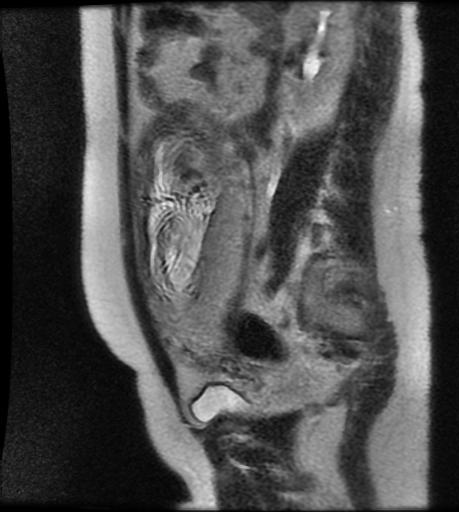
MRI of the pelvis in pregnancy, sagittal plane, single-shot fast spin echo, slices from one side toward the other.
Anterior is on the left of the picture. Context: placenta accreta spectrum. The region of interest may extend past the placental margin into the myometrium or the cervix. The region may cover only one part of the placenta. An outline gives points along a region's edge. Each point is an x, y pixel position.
Image 1: placenta accreta region of interest, outline 231,190 252,193 248,247 239,297 228,320 230,346 225,358 212,367 191,363 164,341 149,317 142,277 144,274 174,311 188,310 198,298 208,226 218,201.
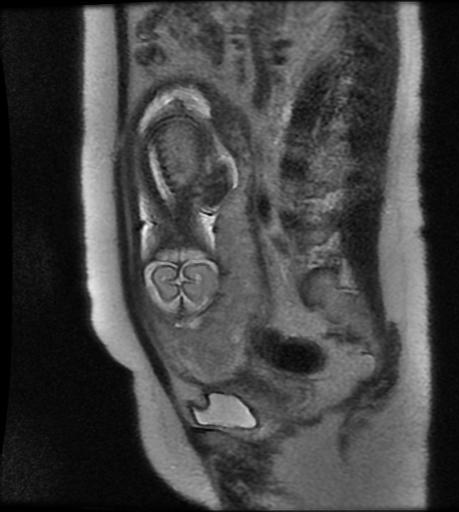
Image 2: region of interest, outline 248,184 268,301 267,317 248,330 254,359 275,374 307,381 311,395 288,415 234,389 187,379 167,362 140,299 168,327 188,333 214,316 225,284 216,221 233,193.
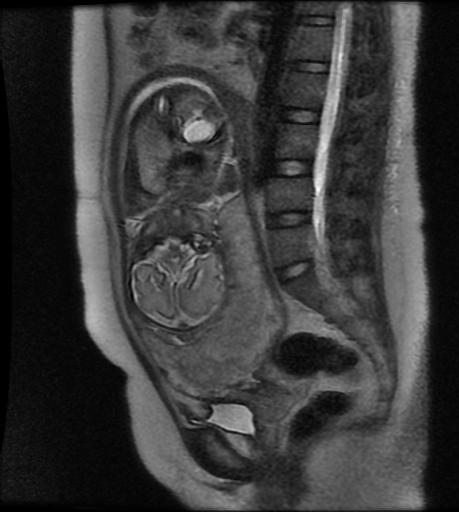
Image 3: region of interest, outline 246,191 264,267 281,302 283,323 270,348 271,365 296,378 309,378 306,394 276,419 261,419 240,401 211,401 182,390 145,346 141,332 152,333 166,345 190,347 220,322 229,307 231,279 218,213 225,203.
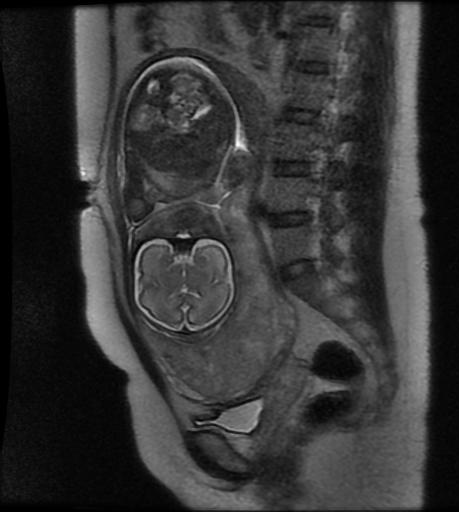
Image 4: region of interest, outline 249,187 250,209 296,321 286,358 261,389 233,403 208,405 184,397 166,380 138,321 198,346 217,335 241,293 237,254 221,210 230,195.
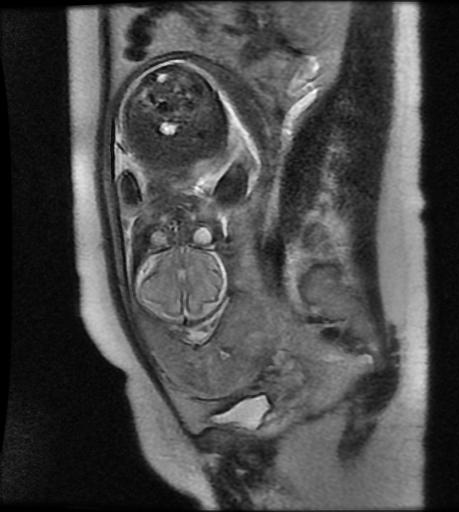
Image 5: region of interest, outline 267,179 259,244 277,322 269,359 253,382 226,396 190,394 164,378 142,343 135,313 178,343 200,347 214,336 236,288 230,224.
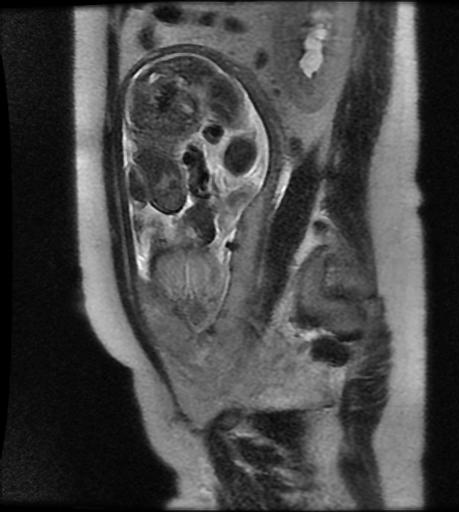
Image 6: region of interest, outline 264,191 273,197 254,273 252,310 244,319 245,367 206,390 168,358 146,323 138,296 139,279 149,284 167,311 202,334 221,313 231,289 241,216.
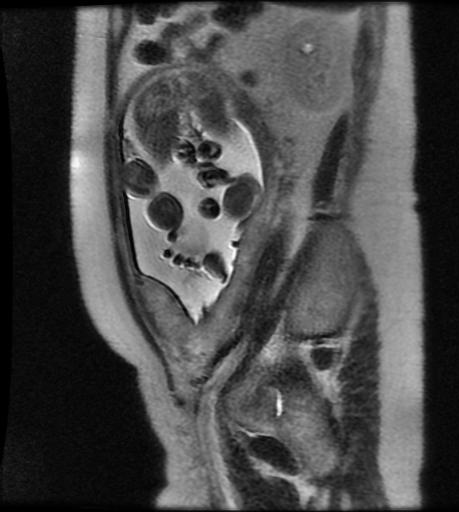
Image 7: region of interest, outline 255,207 268,207 272,220 240,325 230,347 199,383 189,378 165,350 139,298 136,282 139,275 164,285 174,294 194,326 202,327 231,283 243,236.